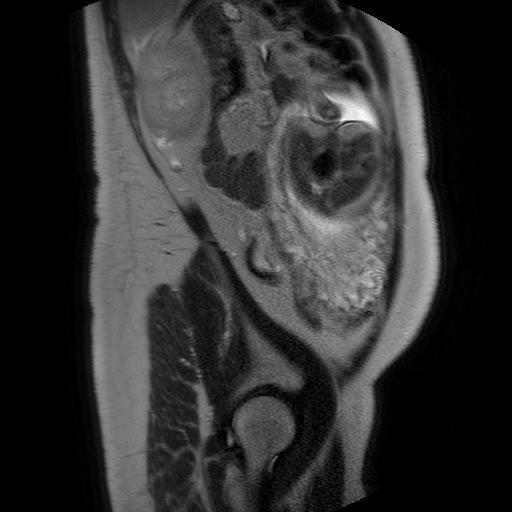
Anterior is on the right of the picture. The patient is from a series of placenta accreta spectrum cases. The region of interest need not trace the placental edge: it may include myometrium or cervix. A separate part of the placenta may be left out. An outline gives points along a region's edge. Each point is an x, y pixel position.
Placental MRI, sagittal, single-shot turbo spin echo (ssh-TSE).
{"placenta accreta region of interest": "outline (273, 199) (273, 230) (310, 314) (329, 329) (364, 317) (387, 271) (390, 204) (361, 227) (318, 243) (304, 237)"}
The region is at most about 55% as thick as it is long.